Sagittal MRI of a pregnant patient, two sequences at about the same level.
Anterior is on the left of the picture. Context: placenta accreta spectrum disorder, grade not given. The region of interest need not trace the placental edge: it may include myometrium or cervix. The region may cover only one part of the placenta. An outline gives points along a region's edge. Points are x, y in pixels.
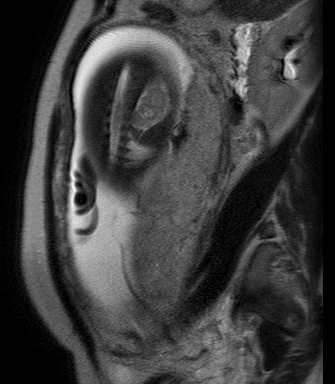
Image 1, single-shot TSE: placental region of interest, outline 199,65 217,74 224,103 223,178 180,305 166,319 138,289 135,230 152,181 175,160 188,134 191,89.
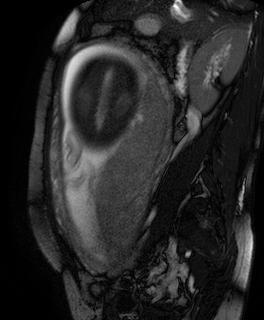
Image 2, balanced turbo field echo: region of interest, outline 148,57 170,86 173,148 132,264 111,274 94,191 107,163 142,120 149,81.